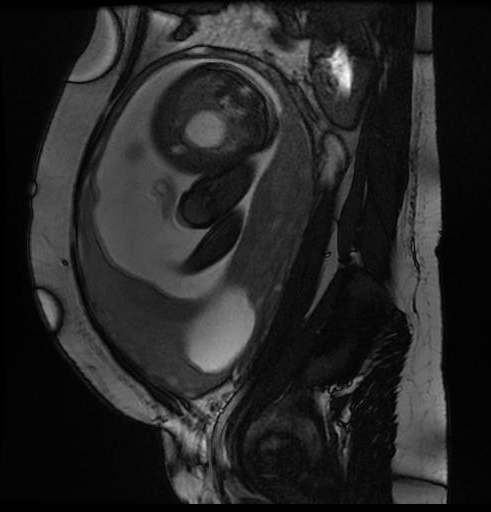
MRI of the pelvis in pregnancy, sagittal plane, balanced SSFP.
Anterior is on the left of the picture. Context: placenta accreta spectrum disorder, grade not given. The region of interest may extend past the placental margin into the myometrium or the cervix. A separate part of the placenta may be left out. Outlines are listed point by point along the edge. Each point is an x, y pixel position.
The placental region of interest spans about 55% of the picture's height.
{"placental region of interest": "outline (291, 107) (313, 144) (314, 200) (268, 327) (249, 365) (234, 379) (188, 398) (166, 392) (119, 349) (92, 304) (83, 276) (79, 229) (87, 182) (94, 171) (96, 230) (109, 265) (170, 298) (205, 300) (202, 314) (186, 330) (188, 350) (197, 368) (217, 372) (238, 358) (257, 327) (258, 315) (242, 284) (231, 281) (226, 271) (244, 230) (253, 192) (277, 150) (285, 112)"}